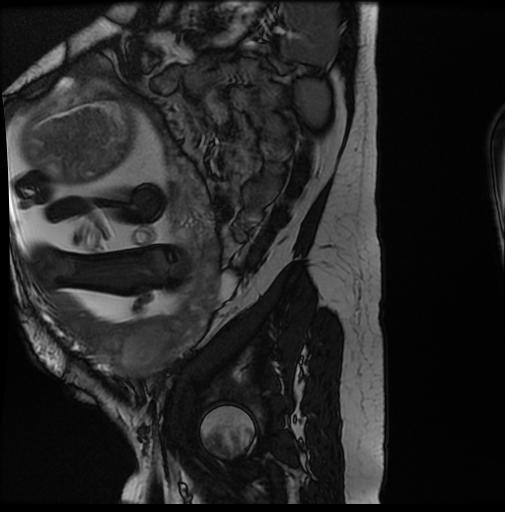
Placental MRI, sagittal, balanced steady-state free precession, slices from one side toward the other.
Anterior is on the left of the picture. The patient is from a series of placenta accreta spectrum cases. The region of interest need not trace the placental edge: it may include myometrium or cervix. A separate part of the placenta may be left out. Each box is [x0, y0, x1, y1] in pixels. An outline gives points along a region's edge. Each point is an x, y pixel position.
Image 1: placental region of interest, outline 171,151 186,156 206,190 220,284 205,329 182,354 159,370 111,372 80,359 54,333 37,312 24,275 43,294 67,298 119,327 180,311 197,265 175,222.
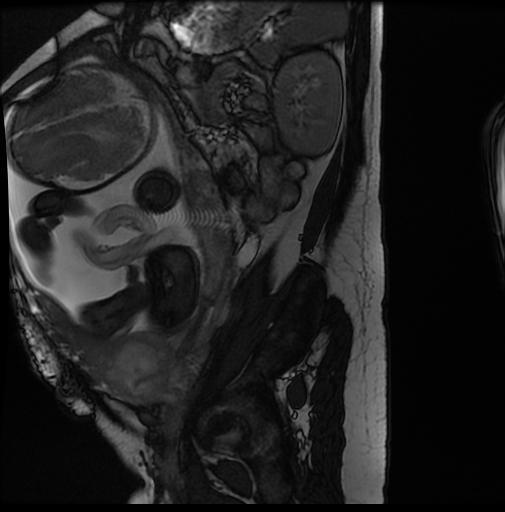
Image 2: region of interest, outline 184,131 223,191 230,221 229,289 220,327 188,399 150,402 122,398 98,384 51,343 32,310 31,292 60,306 90,332 116,337 182,330 195,319 206,306 206,249 190,203.
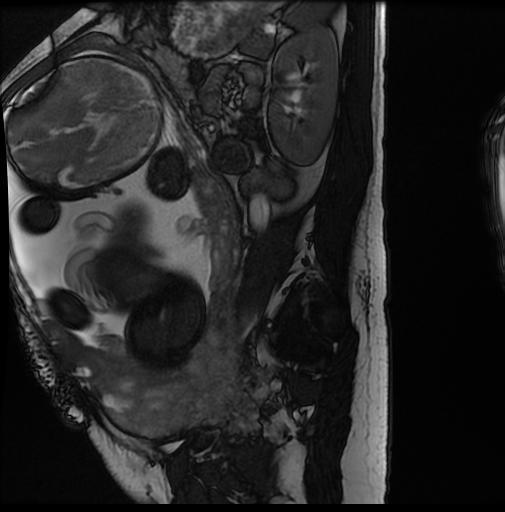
Image 3: region of interest, outline 202,167 228,185 241,213 235,319 242,378 230,409 205,431 179,440 148,440 113,424 77,382 57,355 46,320 143,370 181,370 190,363 206,340 214,291 213,255 195,179.
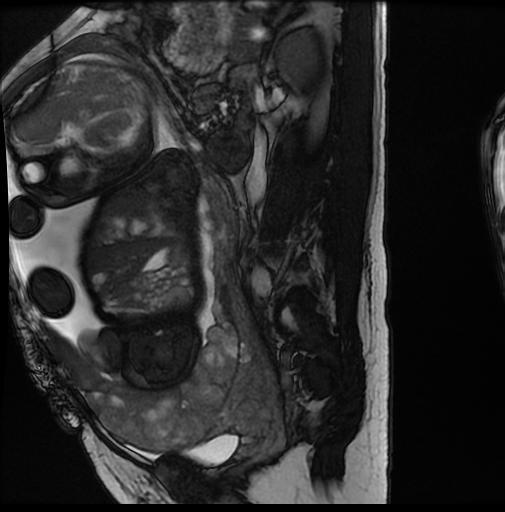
Image 4: region of interest, outline 220,259 235,274 269,351 282,390 277,428 174,451 154,451 105,429 74,393 31,311 103,381 145,393 182,389 207,344.
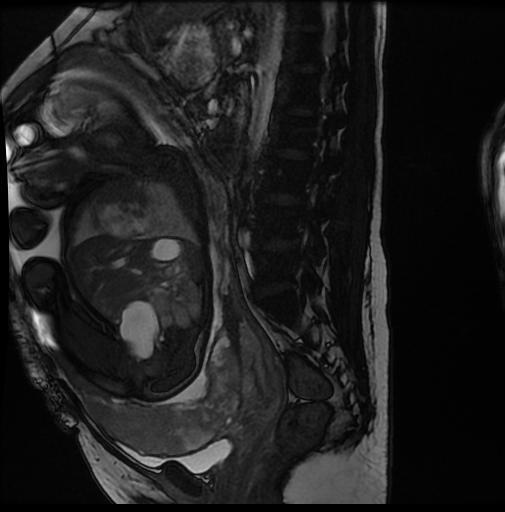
Image 5: region of interest, outline 229,289 285,373 283,401 269,434 222,435 208,447 168,457 138,453 102,431 50,354 99,399 149,406 201,400 210,392 207,366 224,328.
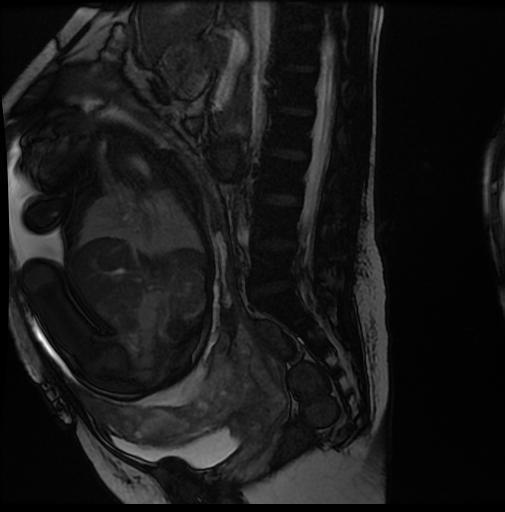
Image 6: region of interest, outline 225,285 246,311 284,390 281,413 253,432 230,435 229,425 172,450 128,442 95,424 64,382 99,402 116,406 165,410 196,399 220,323 219,294.
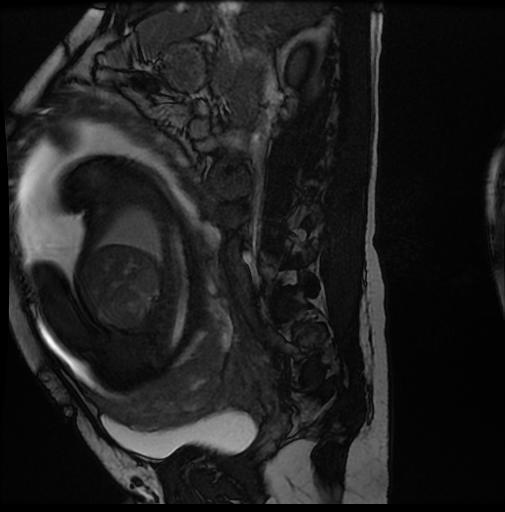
Image 7: region of interest, outline 206,252 221,265 236,304 258,336 280,399 271,415 246,409 156,432 126,427 94,402 79,380 107,396 133,396 151,389 182,363 197,345 207,316.
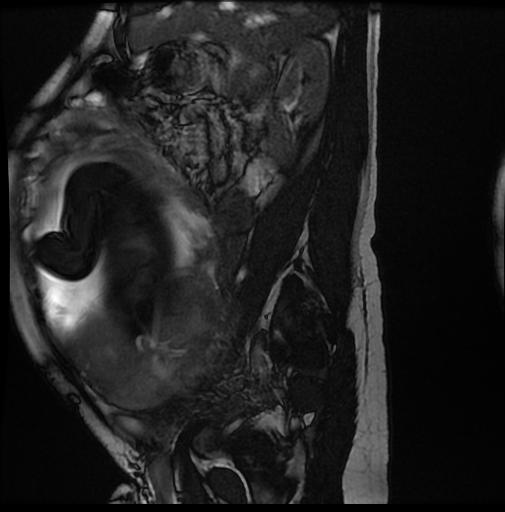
Image 8: region of interest, outline 211,243 219,285 218,336 202,379 144,405 121,405 100,396 64,353 84,318 96,308 150,350 178,287.
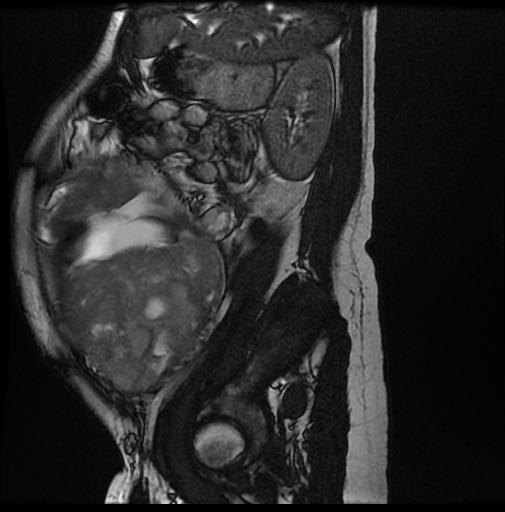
Image 9: region of interest, box [47, 237, 226, 393].